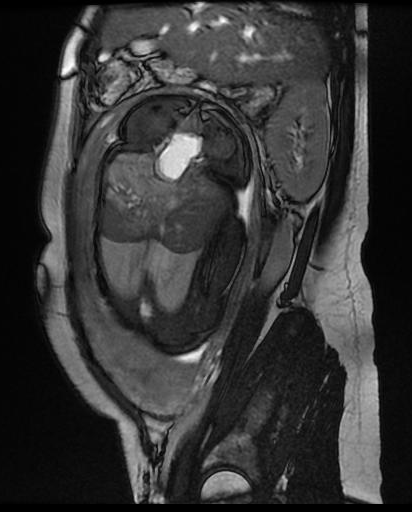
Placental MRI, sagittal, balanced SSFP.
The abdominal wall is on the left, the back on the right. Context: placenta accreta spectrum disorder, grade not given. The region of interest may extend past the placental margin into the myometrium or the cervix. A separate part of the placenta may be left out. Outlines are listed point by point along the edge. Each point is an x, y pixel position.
Position of the region of interest for placenta accreta: outline 93,137 104,137 93,169 89,196 89,270 103,311 125,335 163,359 186,366 214,367 192,401 179,414 145,414 131,404 93,355 80,319 76,290 77,177 82,154.
- The region fills about 4% of the picture.
- From top to bottom the region covers roughly 55% of the picture.